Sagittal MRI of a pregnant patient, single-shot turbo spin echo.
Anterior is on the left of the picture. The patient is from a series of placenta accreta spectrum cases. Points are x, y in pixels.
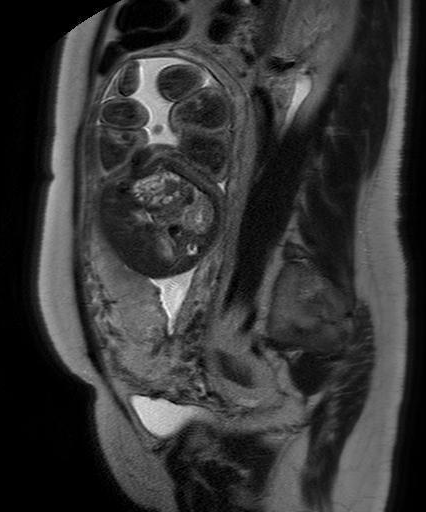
Position of the iliopsoas muscle: (271, 199).
Position of the subcutaneous fat: (374, 281), (370, 428) and (150, 475).
Position of the hip bone: (288, 306).
Position of the placenta: (148, 315) and (146, 364).
Position of the gluteal muscle: (358, 355).
Position of the hip or thigh muscle: (245, 450).